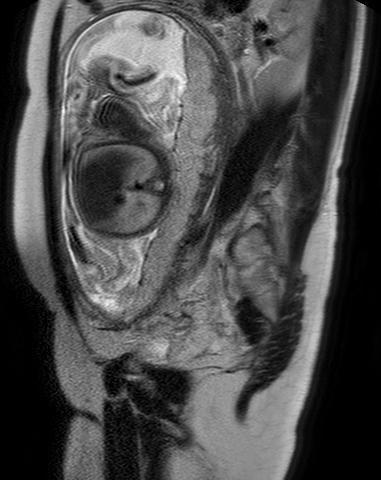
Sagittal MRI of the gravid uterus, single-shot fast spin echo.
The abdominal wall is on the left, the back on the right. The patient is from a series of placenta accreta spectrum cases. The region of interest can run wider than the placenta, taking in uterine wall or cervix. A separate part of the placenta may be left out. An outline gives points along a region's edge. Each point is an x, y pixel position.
- At its thickest the placenta accreta region of interest measures about 15% of its long extent.
- It spans about 65% of the picture's height.
Position of the placenta accreta region of interest: outline (190, 19) (198, 20) (216, 40) (233, 81) (231, 135) (204, 212) (183, 247) (158, 306) (144, 319) (123, 325) (139, 293) (148, 250) (178, 191) (172, 144) (181, 128) (190, 84).